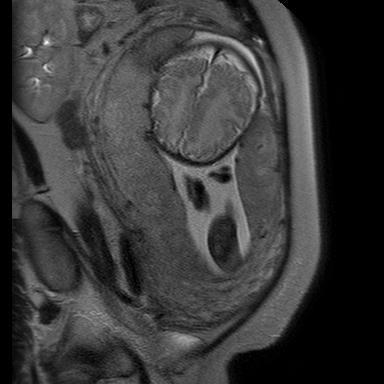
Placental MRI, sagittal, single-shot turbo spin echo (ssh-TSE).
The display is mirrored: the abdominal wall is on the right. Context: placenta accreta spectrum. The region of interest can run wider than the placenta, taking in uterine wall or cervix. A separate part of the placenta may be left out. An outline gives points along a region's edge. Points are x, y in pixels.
{"placental region of interest": "outline 190,27 154,32 120,50 97,78 84,116 91,158 108,200 133,238 149,302 176,326 191,327 220,320 261,296 282,255 284,181 279,133 274,122 263,116 238,149 249,252 229,277 215,275 199,259 187,235 182,206 144,127 150,71 162,54 192,34"}
From top to bottom the region covers roughly 80% of the picture. It takes up about 18% of the picture's area.